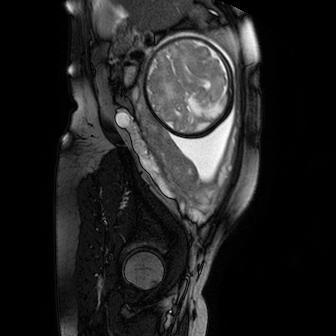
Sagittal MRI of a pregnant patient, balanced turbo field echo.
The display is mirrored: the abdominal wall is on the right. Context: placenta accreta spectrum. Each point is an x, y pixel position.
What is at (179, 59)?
Fetal brain.
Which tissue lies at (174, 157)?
Placenta.
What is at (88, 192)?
Gluteal muscle.
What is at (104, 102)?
Iliopsoas muscle.
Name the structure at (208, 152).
Amniotic fluid.